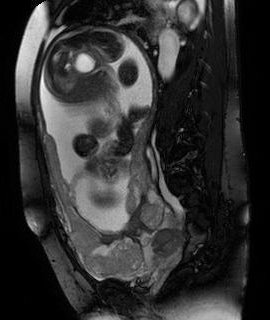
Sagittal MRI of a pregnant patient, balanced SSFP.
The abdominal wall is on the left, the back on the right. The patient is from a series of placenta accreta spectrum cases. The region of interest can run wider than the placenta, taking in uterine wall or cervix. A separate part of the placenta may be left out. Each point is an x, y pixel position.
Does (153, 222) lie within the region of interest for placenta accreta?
Yes.
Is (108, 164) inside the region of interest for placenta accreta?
No.